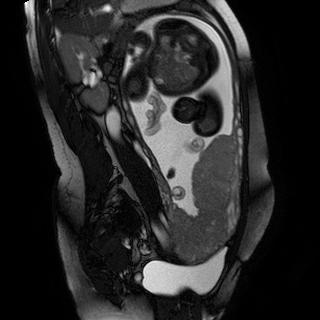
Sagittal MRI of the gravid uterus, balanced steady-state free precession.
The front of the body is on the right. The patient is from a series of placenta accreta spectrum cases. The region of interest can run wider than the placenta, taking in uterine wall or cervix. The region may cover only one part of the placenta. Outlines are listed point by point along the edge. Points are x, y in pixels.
Position of the region of interest for placenta accreta: outline 226,135 218,136 195,164 197,216 193,219 175,206 168,208 170,242 185,262 198,263 217,251 238,223 242,147 236,137.
Measurements: The region spans about 40% of the picture's height.